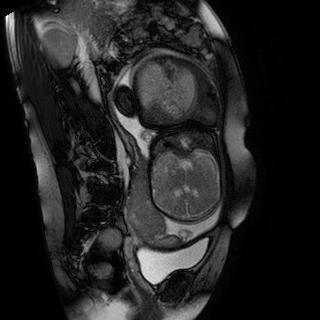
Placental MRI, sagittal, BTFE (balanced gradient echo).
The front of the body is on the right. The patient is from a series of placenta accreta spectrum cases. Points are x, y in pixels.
Amniotic fluid: (132, 125).
Fetal brain: (203, 181) and (177, 211).
Placenta: (146, 215).
Pubic bone: (176, 287).